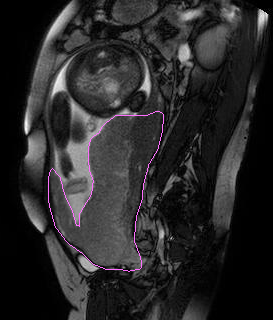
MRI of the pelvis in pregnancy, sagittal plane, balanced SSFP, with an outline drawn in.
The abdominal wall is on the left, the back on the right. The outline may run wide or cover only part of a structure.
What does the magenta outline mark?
The placental region of interest. It is at most about 35% as thick as it is long. It fills about 11% of the picture.